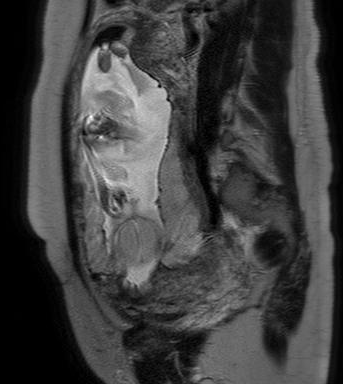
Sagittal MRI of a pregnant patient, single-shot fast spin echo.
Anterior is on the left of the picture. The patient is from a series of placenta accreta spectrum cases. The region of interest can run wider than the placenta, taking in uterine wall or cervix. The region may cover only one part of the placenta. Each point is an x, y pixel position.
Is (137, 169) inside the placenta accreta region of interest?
No.
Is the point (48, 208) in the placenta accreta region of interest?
No, it lies outside the region.
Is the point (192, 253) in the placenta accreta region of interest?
Yes.